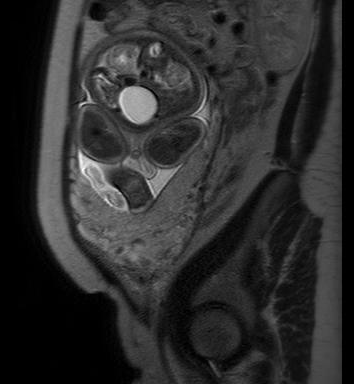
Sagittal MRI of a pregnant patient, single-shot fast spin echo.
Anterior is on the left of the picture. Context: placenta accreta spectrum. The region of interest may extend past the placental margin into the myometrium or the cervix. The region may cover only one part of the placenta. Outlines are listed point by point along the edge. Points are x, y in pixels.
{"placenta accreta region of interest": "outline 215,133 193,235 185,250 157,275 138,278 118,268 76,231 69,197 75,174 103,204 121,214 138,214 149,209 187,159"}
The region fills about 7% of the picture. It spans about 40% of the picture's height.